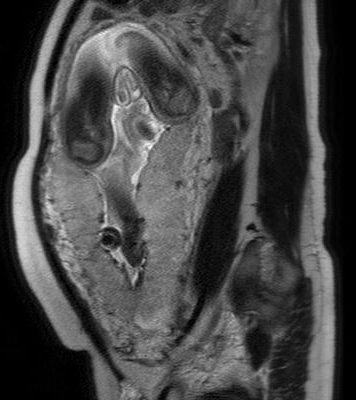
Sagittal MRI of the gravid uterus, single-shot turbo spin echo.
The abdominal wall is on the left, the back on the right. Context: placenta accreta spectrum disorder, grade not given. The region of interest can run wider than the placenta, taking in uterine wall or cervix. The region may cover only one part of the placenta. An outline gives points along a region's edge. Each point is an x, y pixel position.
Position of the placenta accreta region of interest: outline (208, 111) (213, 156) (209, 195) (191, 249) (172, 340) (159, 359) (124, 355) (78, 297) (51, 245) (39, 214) (40, 175) (53, 148) (101, 193) (103, 224) (95, 248) (108, 256) (132, 294) (144, 271) (144, 231) (136, 194) (140, 174) (153, 144) (168, 127).
The region fills about 15% of the picture. It spans about 60% of the picture's height.